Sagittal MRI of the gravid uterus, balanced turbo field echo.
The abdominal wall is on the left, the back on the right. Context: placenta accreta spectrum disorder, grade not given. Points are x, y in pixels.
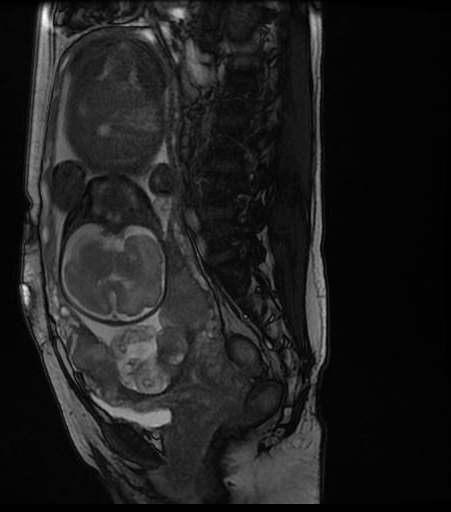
Fetal trunk: (122, 57) and (125, 145).
Maternal vertebral body: (248, 114).
Fetal brain: (85, 289).
Placenta: (182, 383).
Cervix: (188, 435).